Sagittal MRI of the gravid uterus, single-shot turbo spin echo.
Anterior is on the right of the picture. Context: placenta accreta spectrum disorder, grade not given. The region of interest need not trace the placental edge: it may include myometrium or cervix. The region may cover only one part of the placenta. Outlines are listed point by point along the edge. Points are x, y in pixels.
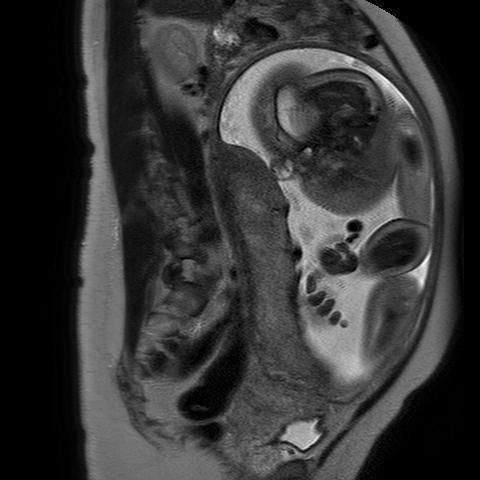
Region of interest for placenta accreta: outline (218, 142) (211, 143) (211, 169) (252, 344) (267, 375) (292, 386) (327, 385) (327, 371) (307, 352) (298, 327) (281, 194) (255, 154).
- The region takes up about 6% of the picture's area.
- From top to bottom the region covers roughly 50% of the picture.